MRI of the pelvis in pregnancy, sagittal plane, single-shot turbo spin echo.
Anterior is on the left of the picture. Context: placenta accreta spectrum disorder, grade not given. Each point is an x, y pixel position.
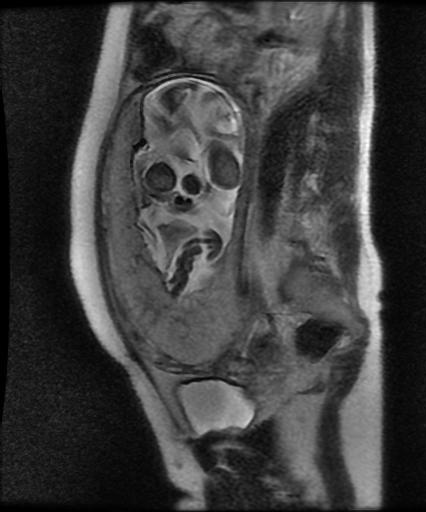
Maternal bowel: (201, 38) and (156, 54).
Amniotic fluid: (207, 217).
Placenta: (224, 315).
Rectum or sigmoid colon: (315, 338).